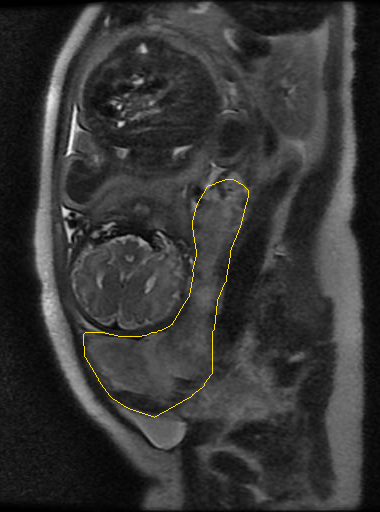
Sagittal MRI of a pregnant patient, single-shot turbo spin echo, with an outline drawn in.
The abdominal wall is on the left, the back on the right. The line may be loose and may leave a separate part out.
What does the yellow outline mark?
The placental region of interest. It is at most about 30% as thick as it is long.